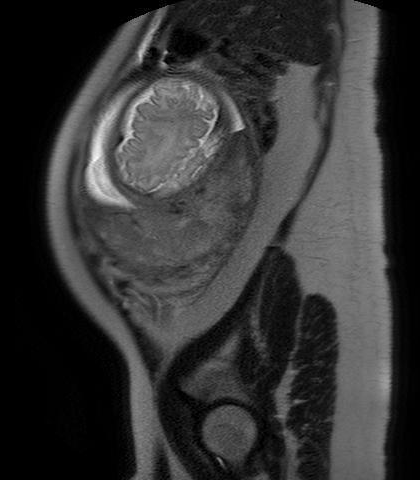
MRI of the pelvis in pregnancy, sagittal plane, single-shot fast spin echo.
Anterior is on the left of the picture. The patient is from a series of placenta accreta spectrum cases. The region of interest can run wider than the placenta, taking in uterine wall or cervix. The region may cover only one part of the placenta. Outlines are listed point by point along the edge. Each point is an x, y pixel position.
Region of interest for placenta accreta: outline 249,129 260,155 257,190 239,240 198,286 149,292 110,271 83,241 75,211 85,202 145,213 190,207 223,170 236,132.
The region takes up about 7% of the picture's area.